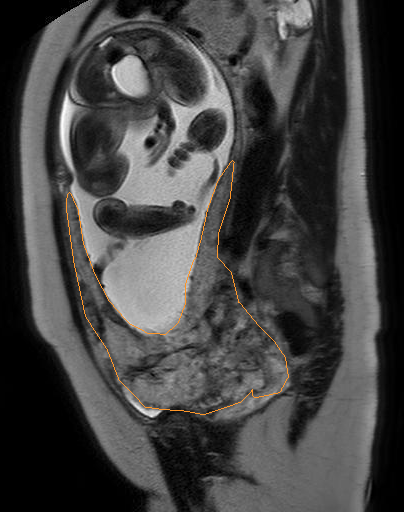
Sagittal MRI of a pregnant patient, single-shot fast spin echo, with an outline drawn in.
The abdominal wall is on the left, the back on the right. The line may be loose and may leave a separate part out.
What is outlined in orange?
The placenta accreta region of interest. From top to bottom the region covers roughly 50% of the picture.